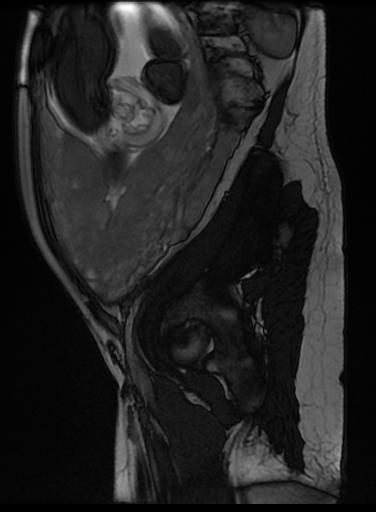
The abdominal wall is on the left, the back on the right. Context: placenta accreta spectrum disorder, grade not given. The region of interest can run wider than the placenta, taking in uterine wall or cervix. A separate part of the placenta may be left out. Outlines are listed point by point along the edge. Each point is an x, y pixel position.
Placental MRI, sagittal, balanced steady-state free precession.
{"region of interest for placenta accreta": "outline 194,60 210,90 217,136 176,213 169,246 126,295 104,302 49,231 38,131 56,125 91,149 102,165 99,198 112,211 130,170 159,144 180,110"}
The region spans about 45% of the picture's height. It takes up about 10% of the picture's area.